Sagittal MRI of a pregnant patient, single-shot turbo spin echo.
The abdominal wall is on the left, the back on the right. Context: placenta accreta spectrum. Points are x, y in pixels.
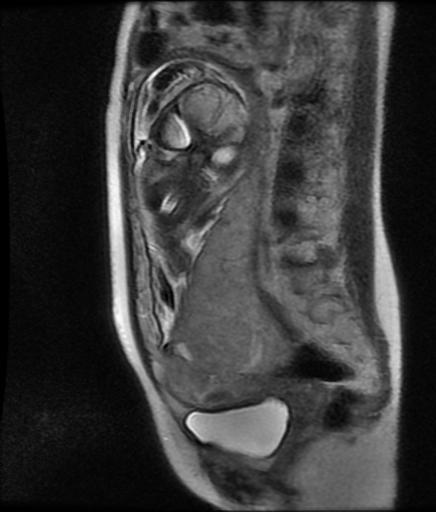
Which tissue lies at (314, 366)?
Rectum or sigmoid colon.
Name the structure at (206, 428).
Maternal bladder.
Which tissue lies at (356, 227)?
Paraspinal muscle.
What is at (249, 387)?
Myometrium.